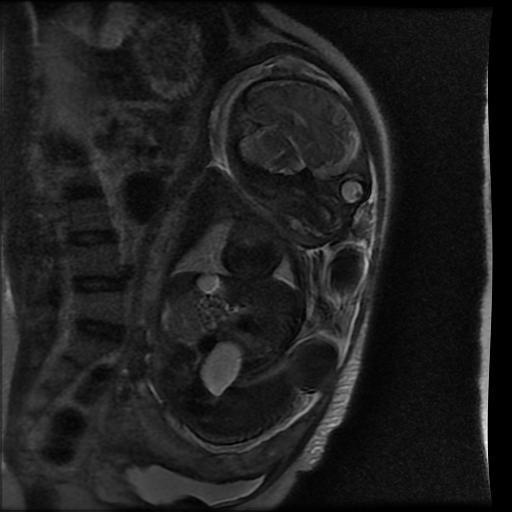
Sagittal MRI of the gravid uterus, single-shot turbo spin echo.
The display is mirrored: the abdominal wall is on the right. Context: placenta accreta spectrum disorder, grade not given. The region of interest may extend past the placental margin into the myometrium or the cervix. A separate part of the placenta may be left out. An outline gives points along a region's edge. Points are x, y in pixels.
The region of interest for placenta accreta spans about 20% of the picture's height. It takes up about 3% of the picture's area.
{"region of interest for placenta accreta": "outline 136,376 105,414 106,436 124,458 169,467 205,483 249,478 271,466 307,430 318,408 250,451 207,451 165,419"}